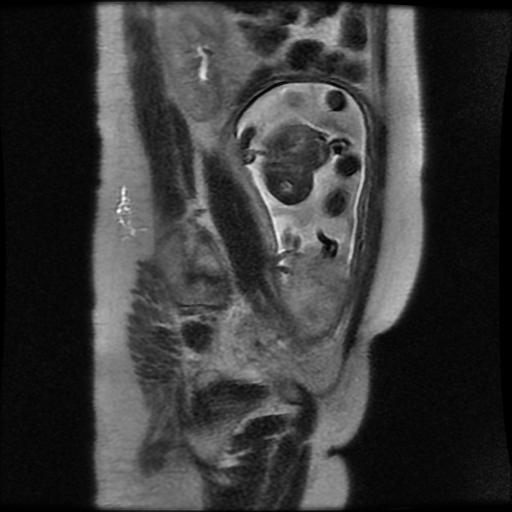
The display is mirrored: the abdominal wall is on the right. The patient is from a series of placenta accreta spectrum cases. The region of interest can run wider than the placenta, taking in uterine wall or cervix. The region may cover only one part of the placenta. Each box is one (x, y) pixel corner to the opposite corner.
Placental MRI, sagittal, single-shot fast spin echo.
{"placental region of interest": "box (278, 255) to (350, 345)"}
The region fills about 2% of the picture. At its thickest the region measures about 65% of its long extent.